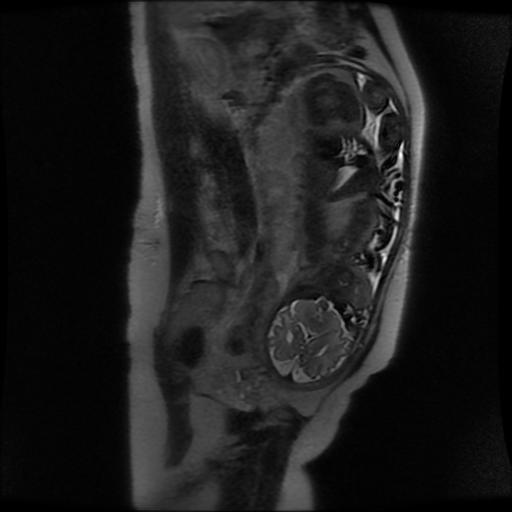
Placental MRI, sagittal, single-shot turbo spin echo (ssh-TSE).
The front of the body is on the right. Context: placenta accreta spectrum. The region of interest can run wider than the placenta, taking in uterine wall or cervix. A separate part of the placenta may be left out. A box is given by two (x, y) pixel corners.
- At its thickest the region of interest for placenta accreta measures about 20% of its long extent.
Position of the region of interest for placenta accreta: box (250, 78)-(297, 287).